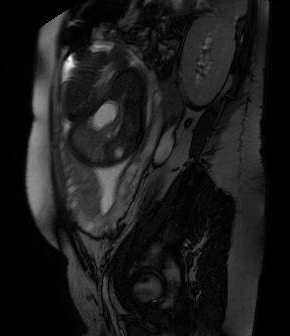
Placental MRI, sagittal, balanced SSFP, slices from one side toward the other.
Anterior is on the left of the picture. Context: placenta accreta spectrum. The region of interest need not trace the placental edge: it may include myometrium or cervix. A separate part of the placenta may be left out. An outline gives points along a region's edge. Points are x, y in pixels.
Image 1: region of interest for placenta accreta, outline 66,145 99,180 100,213 106,220 106,230 100,236 84,231 63,193 61,147.
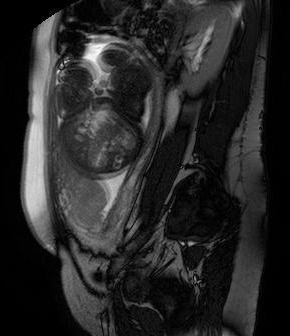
Image 2: region of interest, outline 54,138 61,157 69,170 87,181 99,184 104,193 99,214 105,220 113,214 117,200 123,217 118,227 118,238 115,246 93,247 88,245 67,220 56,191 57,157.
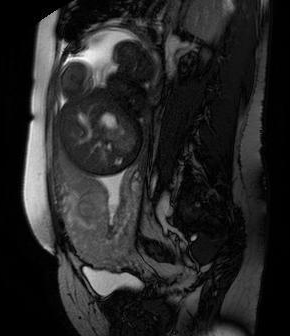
Image 3: region of interest, outline 52,118 57,140 68,162 77,172 97,181 104,189 107,227 115,220 115,205 118,206 120,202 124,175 137,167 144,169 132,257 115,273 105,268 97,270 92,267 80,259 70,245 58,212 52,177.
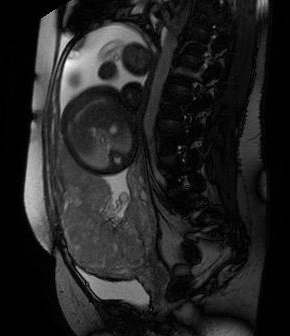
Image 4: region of interest, outline 53,120 69,158 106,184 108,198 102,210 113,220 124,215 131,197 128,172 142,153 159,221 162,261 168,271 159,290 147,291 135,278 102,278 70,258 52,197 49,148.
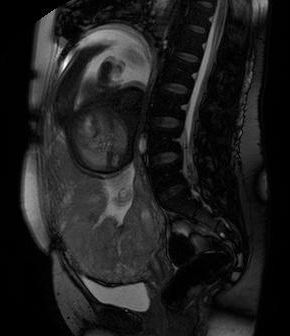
Image 5: region of interest, outline 49,118 54,137 72,168 96,180 104,191 94,213 94,227 112,219 115,226 124,224 134,200 140,161 165,218 166,250 173,267 164,281 105,284 91,280 64,247 51,217 46,181 44,142.
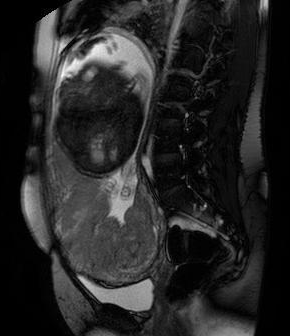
Image 6: region of interest, outline 52,133 69,165 104,195 107,208 102,216 122,227 134,201 140,164 160,212 167,259 175,266 163,278 149,276 135,284 110,287 76,268 54,230 45,180.
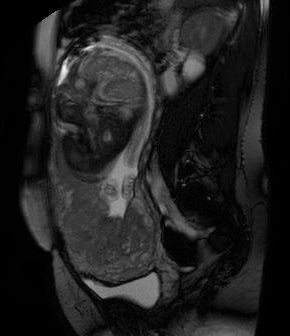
Image 7: region of interest, outline 56,133 69,176 95,187 104,202 105,215 126,214 141,173 158,210 161,240 149,274 99,286 74,267 55,221 51,155.
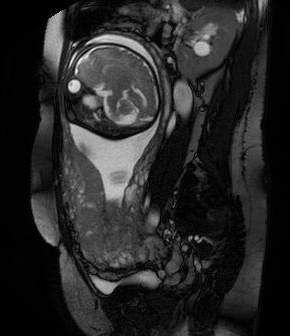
Image 8: region of interest, outline 64,120 78,153 92,159 105,203 119,207 134,172 146,163 151,165 142,216 169,251 157,268 112,277 94,267 76,248 64,220 61,198.
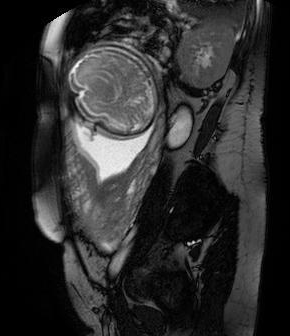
Image 9: region of interest, outline 70,132 100,181 123,173 143,151 161,149 136,215 110,251 87,239 72,215 67,170.